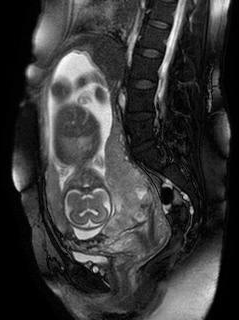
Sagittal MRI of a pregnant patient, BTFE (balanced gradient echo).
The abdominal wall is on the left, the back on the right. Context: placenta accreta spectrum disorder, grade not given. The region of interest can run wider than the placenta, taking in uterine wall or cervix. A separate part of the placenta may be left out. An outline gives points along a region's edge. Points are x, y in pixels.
Measurements: The placental region of interest fills about 10% of the picture.
Placental region of interest: outline 117,106 130,155 151,179 169,229 160,245 143,254 87,254 59,241 44,207 44,172 49,164 57,177 62,215 72,232 79,239 97,235 115,212 106,174 105,143 112,134.